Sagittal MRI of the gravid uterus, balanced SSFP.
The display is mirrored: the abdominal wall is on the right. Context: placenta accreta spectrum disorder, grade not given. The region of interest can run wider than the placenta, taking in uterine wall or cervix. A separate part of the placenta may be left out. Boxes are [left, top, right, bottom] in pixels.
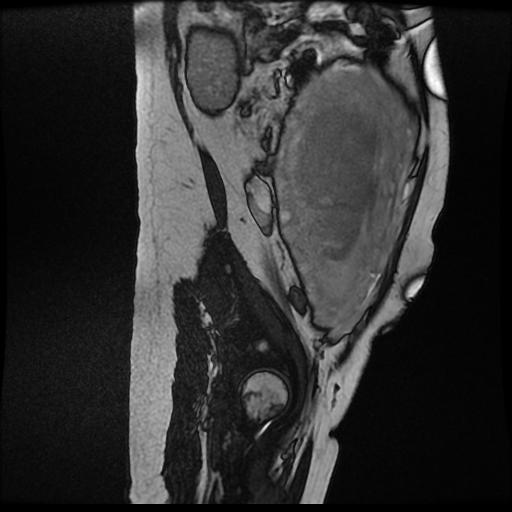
From top to bottom the placental region of interest covers roughly 55% of the picture.
Position of the placental region of interest: box [272, 57, 418, 344].